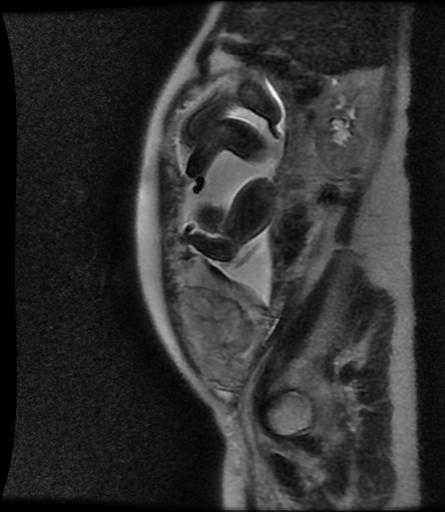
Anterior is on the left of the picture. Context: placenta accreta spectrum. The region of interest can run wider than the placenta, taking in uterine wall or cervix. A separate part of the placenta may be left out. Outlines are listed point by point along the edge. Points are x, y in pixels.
Placental MRI, sagittal, single-shot turbo spin echo.
{"region of interest for placenta accreta": "outline (167, 226) (184, 248) (259, 294) (275, 317) (271, 337) (237, 382) (224, 383) (202, 370) (177, 334) (164, 271)"}
At its thickest the region measures about 50% of its long extent. It fills about 4% of the picture.